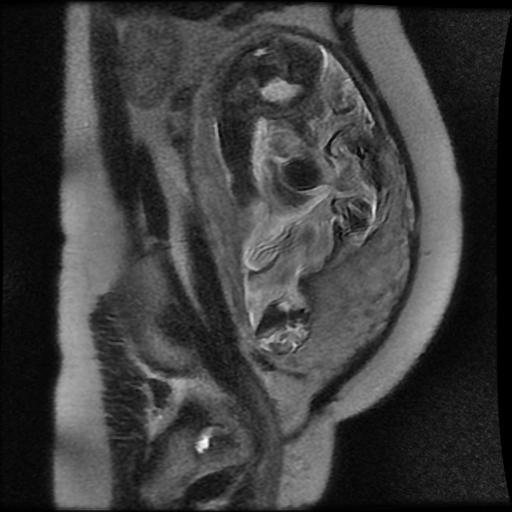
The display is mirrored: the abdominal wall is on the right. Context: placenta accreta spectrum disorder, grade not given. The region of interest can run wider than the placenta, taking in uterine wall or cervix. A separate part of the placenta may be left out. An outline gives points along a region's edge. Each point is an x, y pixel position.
Sagittal MRI of a pregnant patient, single-shot TSE.
Position of the placental region of interest: outline (199, 111) (192, 112) (195, 197) (241, 333) (258, 362) (287, 374) (323, 375) (337, 368) (370, 339) (402, 297) (410, 250) (396, 180) (375, 239) (327, 273) (297, 279) (312, 308) (312, 319) (296, 351) (272, 356) (256, 342) (244, 300) (247, 209) (223, 179) (206, 117).
Measurements: The region spans about 50% of the picture's height.